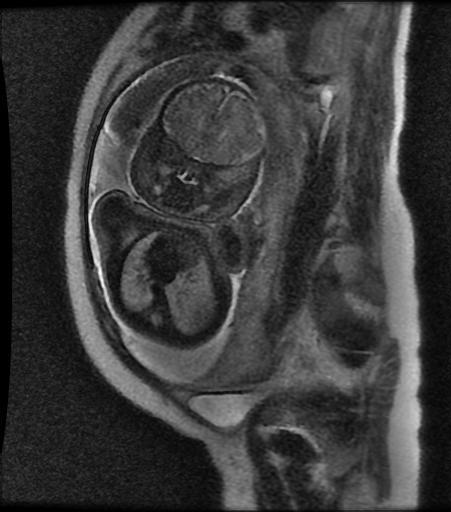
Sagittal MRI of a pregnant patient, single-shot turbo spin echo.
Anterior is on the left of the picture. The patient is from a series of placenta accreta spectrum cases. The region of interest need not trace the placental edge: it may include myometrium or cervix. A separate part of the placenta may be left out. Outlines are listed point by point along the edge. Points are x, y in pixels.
Position of the placenta accreta region of interest: outline 258,68 285,92 301,122 298,172 272,308 275,349 271,375 244,388 188,388 219,362 235,332 242,287 257,258 265,228 265,183 275,145 267,107 250,72.
The region fills about 5% of the picture.